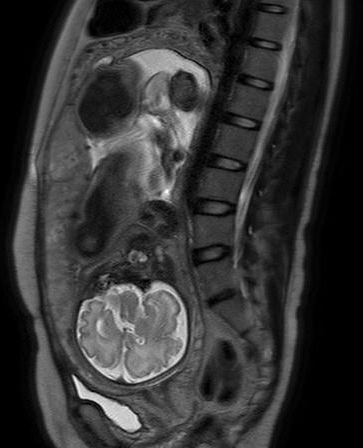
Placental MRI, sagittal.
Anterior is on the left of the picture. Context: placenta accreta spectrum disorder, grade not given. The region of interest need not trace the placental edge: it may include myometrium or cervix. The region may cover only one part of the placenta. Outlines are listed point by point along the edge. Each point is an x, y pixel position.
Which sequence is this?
Single-shot turbo spin echo.
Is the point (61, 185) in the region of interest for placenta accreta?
Yes, it lies within the region.
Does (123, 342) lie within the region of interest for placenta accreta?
No.
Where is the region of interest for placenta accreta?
Region of interest for placenta accreta: outline 66,106 76,120 86,159 84,179 64,237 71,260 67,337 87,369 120,386 158,387 180,370 192,371 197,412 183,425 163,423 147,404 95,388 71,366 57,340 44,297 40,201 48,137.